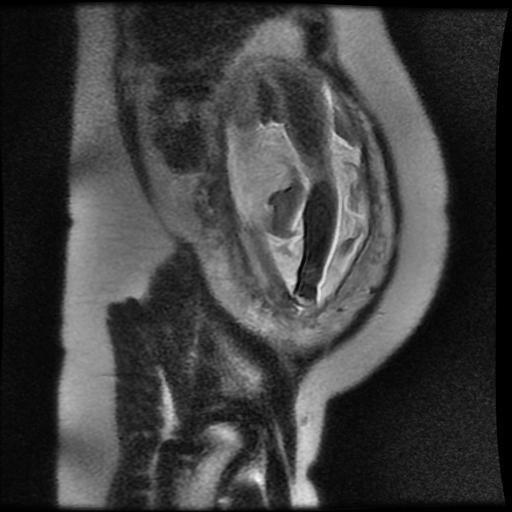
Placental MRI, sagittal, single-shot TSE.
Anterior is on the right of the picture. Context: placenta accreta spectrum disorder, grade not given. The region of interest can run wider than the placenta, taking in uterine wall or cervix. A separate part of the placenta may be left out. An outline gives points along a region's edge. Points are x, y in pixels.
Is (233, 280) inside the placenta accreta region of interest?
Yes.
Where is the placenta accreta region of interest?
Placenta accreta region of interest: outline (363, 131) (375, 222) (337, 300) (304, 318) (282, 319) (256, 297) (211, 153) (201, 201) (217, 289) (244, 319) (267, 333) (299, 342) (324, 337) (359, 319) (380, 279) (392, 204) (382, 156).